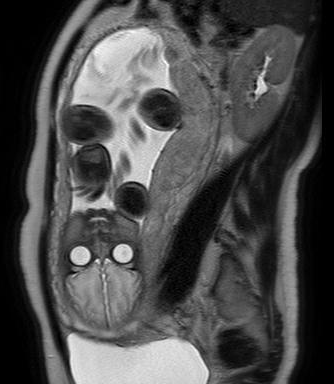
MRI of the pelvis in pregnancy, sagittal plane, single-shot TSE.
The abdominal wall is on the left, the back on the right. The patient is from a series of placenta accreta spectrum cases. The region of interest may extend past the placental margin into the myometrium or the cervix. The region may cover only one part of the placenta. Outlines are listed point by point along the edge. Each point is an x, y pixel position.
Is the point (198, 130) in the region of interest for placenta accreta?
Yes.
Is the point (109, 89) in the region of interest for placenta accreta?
No, it lies outside the region.
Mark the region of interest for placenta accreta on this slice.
Region of interest for placenta accreta: outline 174,35 186,40 205,67 215,88 217,121 212,152 168,237 158,275 156,305 142,324 146,287 142,227 149,210 153,169 185,115 165,56 166,41.